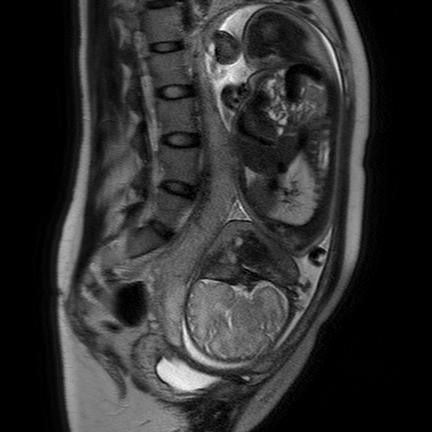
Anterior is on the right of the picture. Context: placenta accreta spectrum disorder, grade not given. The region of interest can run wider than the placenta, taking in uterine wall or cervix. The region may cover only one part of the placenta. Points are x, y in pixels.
Placental MRI, sagittal, single-shot fast spin echo.
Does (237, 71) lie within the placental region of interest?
No.
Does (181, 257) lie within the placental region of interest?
Yes, it is inside.
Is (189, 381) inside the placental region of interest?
No.